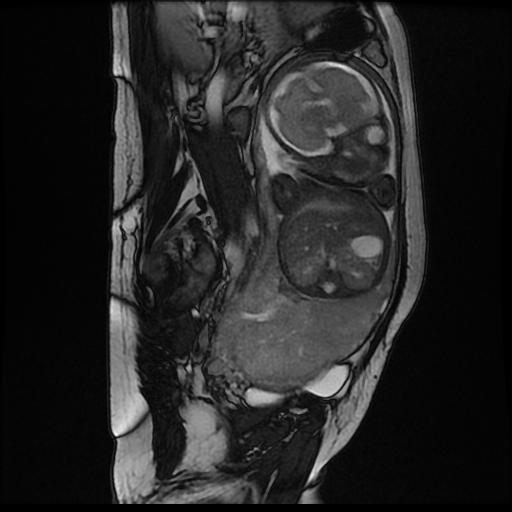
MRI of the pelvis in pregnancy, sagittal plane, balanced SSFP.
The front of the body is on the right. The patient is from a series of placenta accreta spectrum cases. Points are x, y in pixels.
Position of the maternal kidney: (188, 43).
Position of the fetal brain: (292, 104).
Position of the paraspinal muscle: (159, 154).
Position of the iliopsoas muscle: (216, 155).
Position of the fetal limb: (367, 210).
Position of the fetal trunk: (306, 236).
Position of the placenta: (266, 359).
Position of the gluteal muscle: (160, 383).